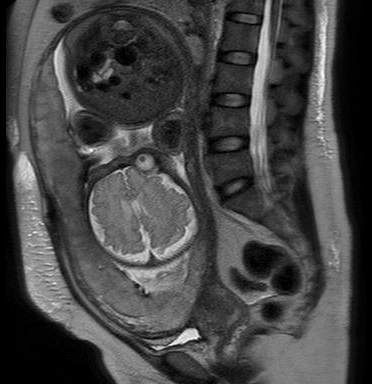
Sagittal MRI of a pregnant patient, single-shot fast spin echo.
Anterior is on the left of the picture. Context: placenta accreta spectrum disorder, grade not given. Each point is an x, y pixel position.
Fetal trunk: (162, 75).
Placenta: (53, 129).
Maternal vertebral body: (227, 166).
Subcutaneous fat: (321, 175) and (327, 218).
Fetal brain: (130, 189).
Myometrium: (209, 253).
Rectum or sigmoid colon: (286, 280).